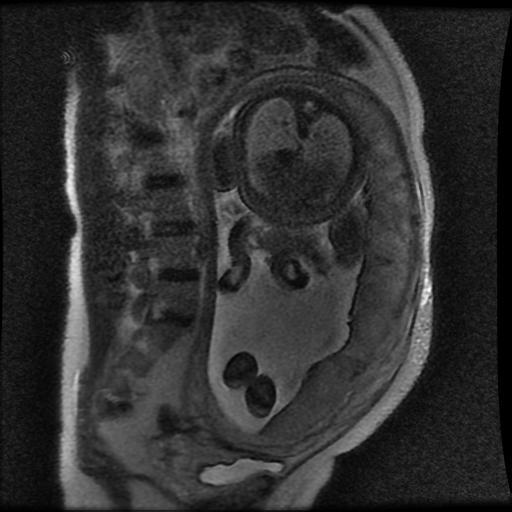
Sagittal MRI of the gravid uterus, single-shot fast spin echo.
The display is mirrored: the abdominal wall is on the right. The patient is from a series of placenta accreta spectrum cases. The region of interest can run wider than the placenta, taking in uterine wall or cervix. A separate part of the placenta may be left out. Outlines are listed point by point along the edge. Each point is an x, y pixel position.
The placental region of interest fills about 6% of the picture.
Placental region of interest: outline (403, 169) (382, 184) (372, 210) (362, 287) (348, 342) (322, 358) (284, 412) (234, 447) (261, 453) (305, 450) (346, 418) (397, 346) (418, 278) (414, 216).